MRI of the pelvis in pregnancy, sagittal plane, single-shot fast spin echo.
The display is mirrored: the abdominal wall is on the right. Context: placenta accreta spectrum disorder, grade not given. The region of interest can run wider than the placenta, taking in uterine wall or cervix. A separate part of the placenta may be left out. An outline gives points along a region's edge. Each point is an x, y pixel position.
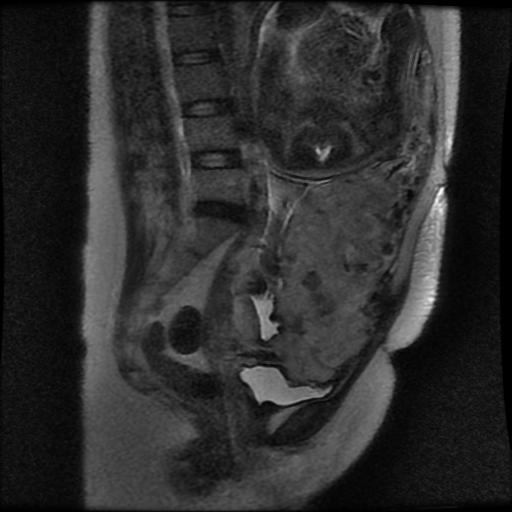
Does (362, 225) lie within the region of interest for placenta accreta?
Yes, it lies within the region.
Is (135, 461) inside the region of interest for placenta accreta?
No, it is outside.
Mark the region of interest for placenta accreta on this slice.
Region of interest for placenta accreta: outline 416,153 322,185 301,199 279,262 276,327 264,335 253,283 265,181 257,170 251,175 239,237 211,287 203,346 213,365 270,364 293,385 327,386 342,371 372,323 394,245 414,205 426,162.